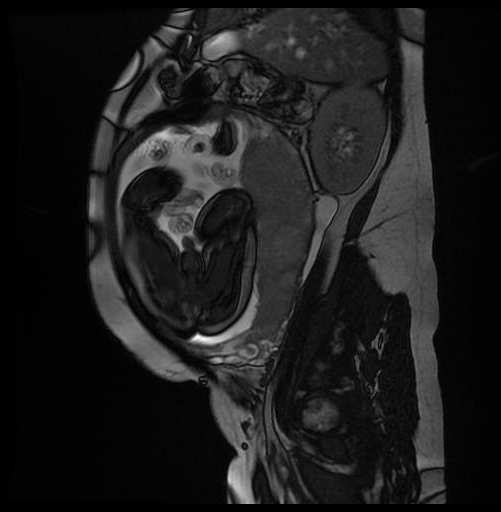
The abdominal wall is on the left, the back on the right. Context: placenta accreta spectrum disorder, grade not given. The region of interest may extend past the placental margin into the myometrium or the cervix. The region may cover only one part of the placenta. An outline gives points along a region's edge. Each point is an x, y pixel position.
Sagittal MRI of the gravid uterus, balanced turbo field echo.
Measurements: At its thickest the placental region of interest measures about 25% of its long extent.
Position of the placental region of interest: outline 248,110 291,137 310,177 314,215 295,303 279,341 261,362 232,365 204,358 204,346 237,336 253,317 260,233 241,174.